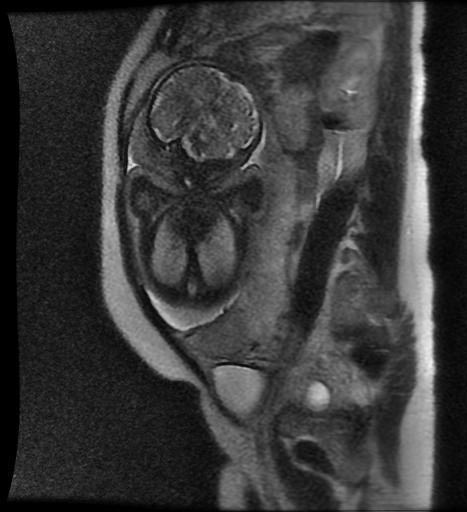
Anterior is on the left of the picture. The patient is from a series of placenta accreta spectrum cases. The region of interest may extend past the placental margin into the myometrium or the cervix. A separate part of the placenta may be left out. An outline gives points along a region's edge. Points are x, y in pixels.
Sagittal MRI of a pregnant patient, single-shot TSE.
- From top to bottom the placental region of interest covers roughly 50% of the picture.
Position of the placental region of interest: outline 269,114 299,173 283,271 291,288 285,338 272,359 228,359 196,352 182,338 217,322 242,294 258,241 258,225 269,216.